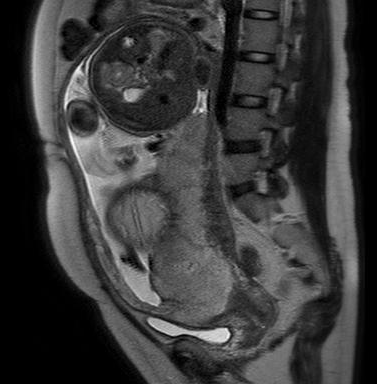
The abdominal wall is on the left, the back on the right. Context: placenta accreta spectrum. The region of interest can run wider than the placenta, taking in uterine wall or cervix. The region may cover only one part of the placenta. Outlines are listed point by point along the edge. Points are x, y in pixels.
Sagittal MRI of the gravid uterus, single-shot turbo spin echo (ssh-TSE).
The placenta accreta region of interest is at most about 35% as thick as it is long. It spans about 55% of the picture's height.
Position of the placenta accreta region of interest: outline (209, 112) (233, 254) (241, 273) (271, 299) (275, 311) (264, 332) (232, 325) (188, 326) (155, 310) (163, 300) (154, 285) (156, 253) (181, 218) (175, 196) (160, 183) (157, 167) (180, 126) (195, 114).